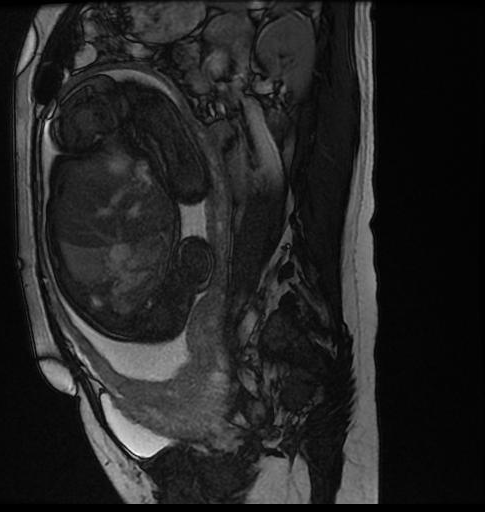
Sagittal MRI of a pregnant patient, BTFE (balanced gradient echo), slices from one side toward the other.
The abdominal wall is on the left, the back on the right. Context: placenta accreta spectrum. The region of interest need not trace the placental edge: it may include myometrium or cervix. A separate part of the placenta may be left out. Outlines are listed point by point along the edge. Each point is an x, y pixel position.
Image 1: placental region of interest, outline (213, 286) (226, 294) (224, 347) (231, 368) (228, 407) (208, 435) (188, 439) (158, 434) (122, 414) (70, 352) (70, 341) (84, 340) (117, 375) (130, 381) (171, 383) (194, 356) (188, 343) (189, 322) (196, 303).
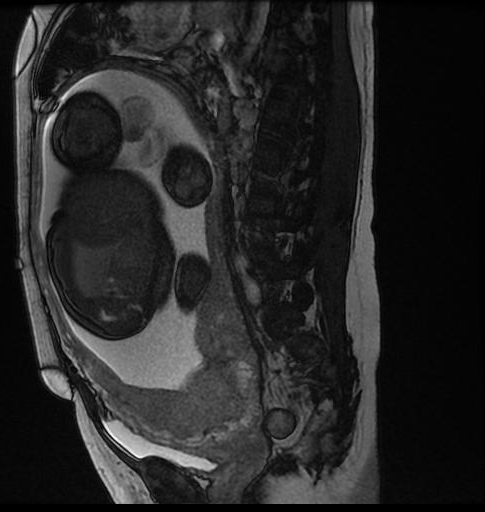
Image 2: region of interest, outline (212, 200) (223, 207) (228, 270) (261, 357) (263, 409) (252, 431) (226, 444) (186, 450) (156, 443) (121, 421) (74, 364) (64, 330) (65, 324) (124, 386) (182, 391) (208, 356) (197, 326) (211, 270) (206, 210).
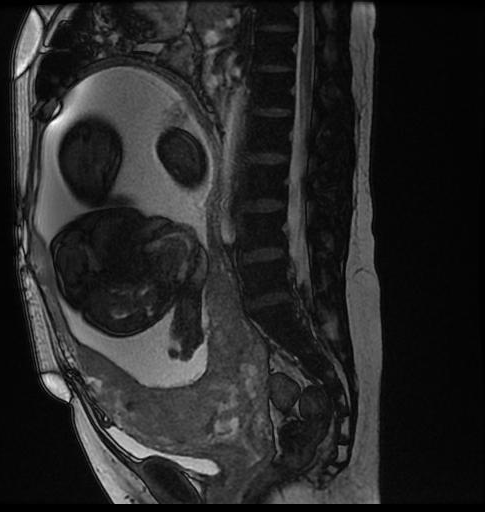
Image 3: region of interest, outline (211, 229) (226, 250) (244, 306) (268, 346) (271, 448) (265, 461) (248, 468) (223, 468) (214, 459) (144, 446) (116, 423) (73, 374) (27, 260) (31, 240) (39, 240) (49, 260) (56, 305) (69, 334) (80, 345) (114, 363) (138, 385) (183, 387) (205, 375) (211, 329) (206, 299).
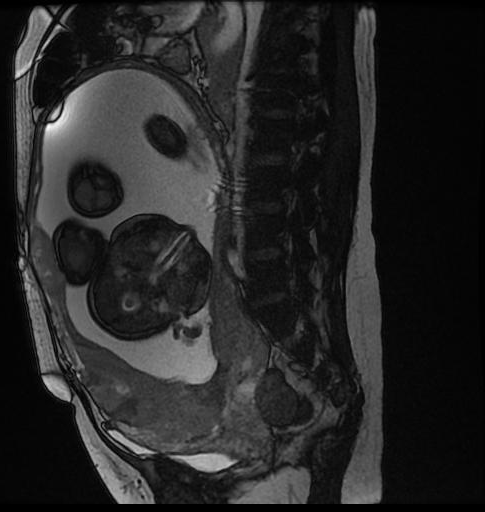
Image 4: region of interest, outline (220, 216) (227, 242) (226, 266) (243, 310) (269, 346) (266, 366) (253, 389) (255, 412) (268, 426) (268, 441) (258, 458) (240, 458) (221, 450) (158, 451) (132, 441) (107, 421) (62, 351) (33, 266) (31, 239) (37, 224) (61, 278) (70, 323) (81, 340) (153, 378) (202, 384) (217, 365) (213, 291) (215, 230).
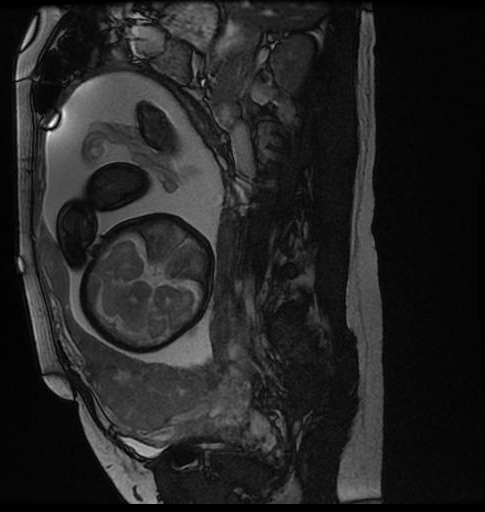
Image 5: region of interest, outline (227, 209) (238, 213) (231, 296) (234, 325) (249, 355) (247, 416) (234, 437) (215, 442) (151, 446) (126, 437) (64, 356) (40, 265) (41, 221) (69, 272) (69, 312) (85, 333) (145, 363) (205, 372) (216, 356) (210, 327).
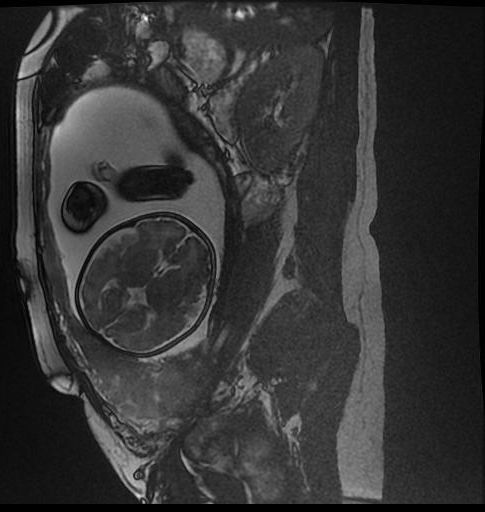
Image 6: region of interest, outline (42, 222) (49, 223) (70, 313) (93, 337) (147, 362) (189, 352) (203, 340) (212, 349) (218, 364) (209, 388) (176, 430) (138, 433) (92, 389) (68, 347) (48, 285).
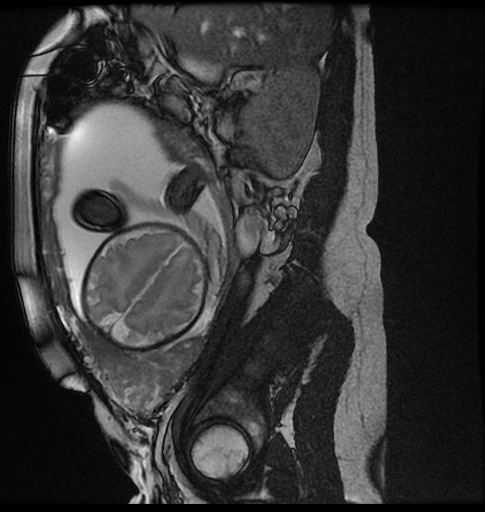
Image 7: region of interest, outline (46, 213) (53, 222) (72, 311) (91, 332) (108, 344) (136, 354) (160, 353) (190, 338) (206, 338) (184, 381) (143, 420) (132, 417) (90, 373) (58, 315) (47, 280) (41, 239).